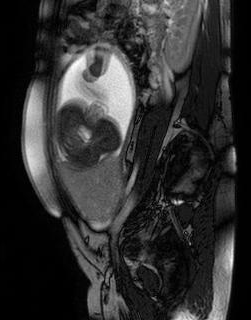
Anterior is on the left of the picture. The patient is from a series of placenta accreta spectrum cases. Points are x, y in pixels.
Sagittal MRI of the gravid uterus, balanced SSFP.
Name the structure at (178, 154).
Hip bone.
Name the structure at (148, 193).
Iliopsoas muscle.
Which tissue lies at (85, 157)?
Fetal trunk.
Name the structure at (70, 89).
Amniotic fluid.
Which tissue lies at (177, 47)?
Maternal kidney.